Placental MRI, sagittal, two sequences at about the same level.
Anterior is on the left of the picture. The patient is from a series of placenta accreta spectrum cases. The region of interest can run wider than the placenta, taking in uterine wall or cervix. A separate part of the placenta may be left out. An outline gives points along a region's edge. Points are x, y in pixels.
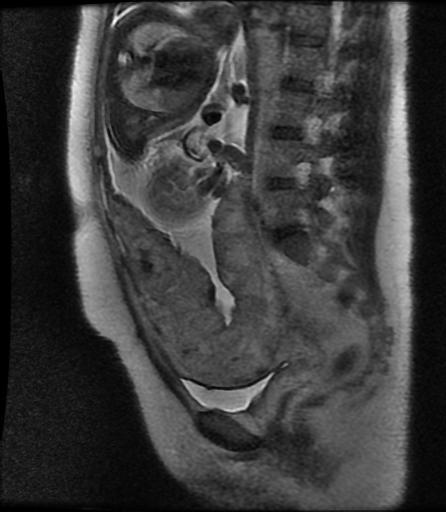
Image 1, single-shot TSE: placenta accreta region of interest, outline (245, 172) (246, 200) (286, 313) (284, 336) (276, 360) (256, 381) (205, 385) (177, 372) (158, 347) (112, 234) (107, 195) (109, 187) (206, 272) (212, 310) (230, 324) (235, 298) (220, 273) (215, 218).
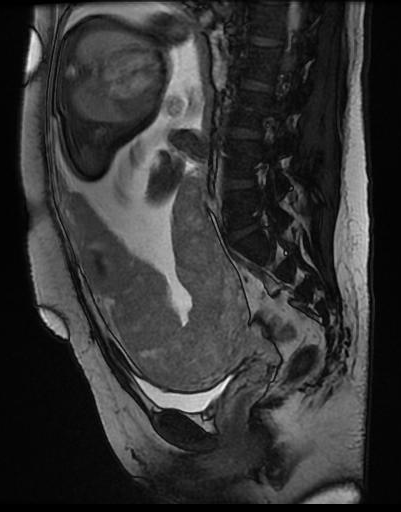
Image 2, balanced SSFP: region of interest, outline (195, 174) (202, 176) (206, 207) (241, 282) (248, 322) (232, 370) (209, 388) (173, 392) (149, 382) (106, 325) (56, 201) (64, 193) (83, 194) (128, 253) (162, 277) (164, 296) (185, 326) (193, 301) (178, 278) (171, 217).